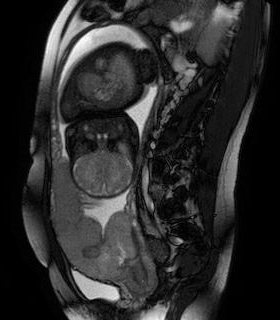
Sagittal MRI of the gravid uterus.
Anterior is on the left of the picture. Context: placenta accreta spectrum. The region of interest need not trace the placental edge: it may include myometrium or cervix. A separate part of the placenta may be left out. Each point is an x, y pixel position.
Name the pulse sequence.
BTFE (balanced gradient echo).
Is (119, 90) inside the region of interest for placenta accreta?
No, it is outside.
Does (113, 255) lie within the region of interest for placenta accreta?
Yes, it is inside.
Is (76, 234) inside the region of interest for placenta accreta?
Yes, it is inside.